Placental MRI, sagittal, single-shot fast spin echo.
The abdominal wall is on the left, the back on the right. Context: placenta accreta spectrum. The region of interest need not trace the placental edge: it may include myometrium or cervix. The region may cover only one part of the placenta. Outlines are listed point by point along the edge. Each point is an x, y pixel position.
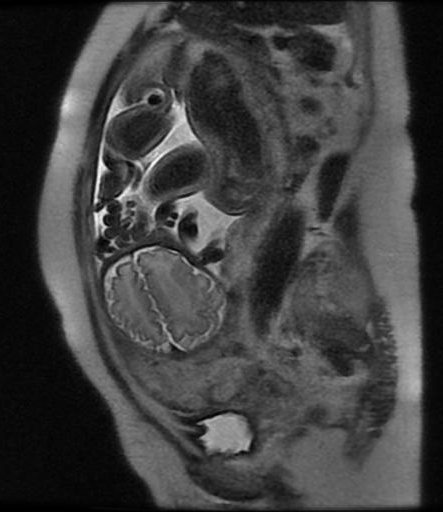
Placenta accreta region of interest: outline (245, 54) (268, 78) (287, 153) (282, 195) (248, 285) (263, 368) (235, 398) (215, 409) (190, 412) (149, 393) (124, 363) (110, 334) (144, 352) (169, 357) (199, 351) (228, 319) (223, 261) (227, 230) (265, 202) (271, 182) (269, 136) (246, 70).
The region takes up about 6% of the picture's area. At its thickest the region measures about 15% of its long extent.